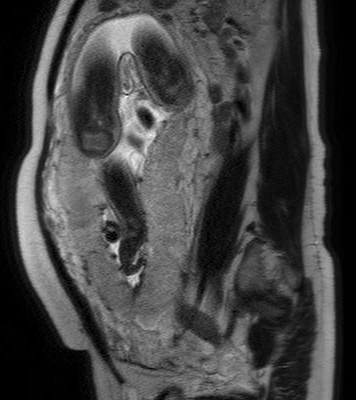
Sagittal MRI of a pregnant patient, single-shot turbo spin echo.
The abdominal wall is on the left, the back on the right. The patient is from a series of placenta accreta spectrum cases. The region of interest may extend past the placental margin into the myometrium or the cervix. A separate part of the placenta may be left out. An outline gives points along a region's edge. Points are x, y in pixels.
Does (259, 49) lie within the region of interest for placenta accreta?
No, it lies outside the region.
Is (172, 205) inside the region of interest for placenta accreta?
Yes, it is inside.
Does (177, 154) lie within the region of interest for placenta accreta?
Yes, it is inside.
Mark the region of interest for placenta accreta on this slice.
Region of interest for placenta accreta: outline 201,107 211,109 211,165 188,251 177,351 160,366 114,357 44,224 42,181 50,146 65,123 92,173 99,226 118,276 130,293 136,292 147,257 142,170 166,124 186,109.